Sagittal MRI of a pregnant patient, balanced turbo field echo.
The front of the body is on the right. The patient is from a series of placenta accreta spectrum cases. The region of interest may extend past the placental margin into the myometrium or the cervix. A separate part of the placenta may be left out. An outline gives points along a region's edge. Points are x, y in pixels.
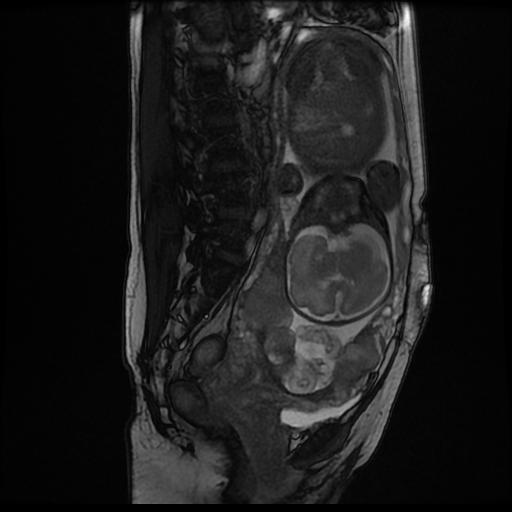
From top to bottom the placental region of interest covers roughly 40% of the picture. It fills about 5% of the picture.
Placental region of interest: outline 277,209 249,267 252,279 236,299 220,351 222,393 236,405 269,404 306,411 335,406 370,383 379,371 401,306 405,229 399,241 397,274 385,305 344,346 323,382 299,394 277,379 293,339.